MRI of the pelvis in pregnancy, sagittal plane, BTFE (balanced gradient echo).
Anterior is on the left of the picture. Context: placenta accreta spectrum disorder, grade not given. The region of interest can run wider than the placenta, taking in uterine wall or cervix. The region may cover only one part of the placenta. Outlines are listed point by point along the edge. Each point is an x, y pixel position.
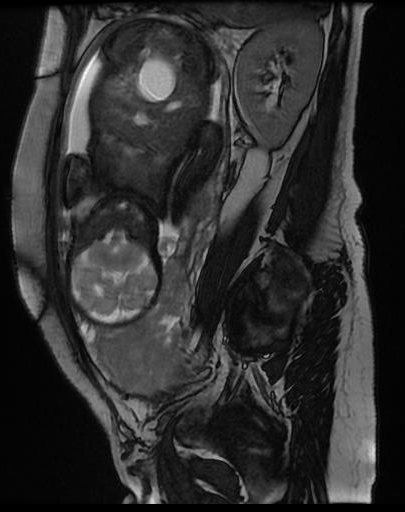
Region of interest for placenta accreta: outline 220,176 213,229 190,282 182,337 182,350 195,371 192,377 155,393 129,394 112,385 99,366 95,333 98,327 132,326 159,305 192,214.
Measurements: The region takes up about 5% of the picture's area. At its thickest the region measures about 30% of its long extent.